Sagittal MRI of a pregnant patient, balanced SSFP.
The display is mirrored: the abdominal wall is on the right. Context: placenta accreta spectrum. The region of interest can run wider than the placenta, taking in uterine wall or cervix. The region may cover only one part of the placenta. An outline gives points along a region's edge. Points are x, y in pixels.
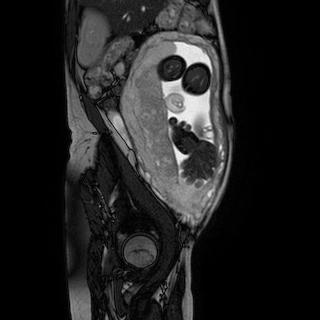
{"placenta accreta region of interest": "outline (168, 31) (151, 35) (139, 50) (120, 103) (137, 161) (147, 181) (166, 197) (176, 183) (176, 169) (154, 66) (174, 51) (170, 44) (172, 33)"}
The region fills about 5% of the picture.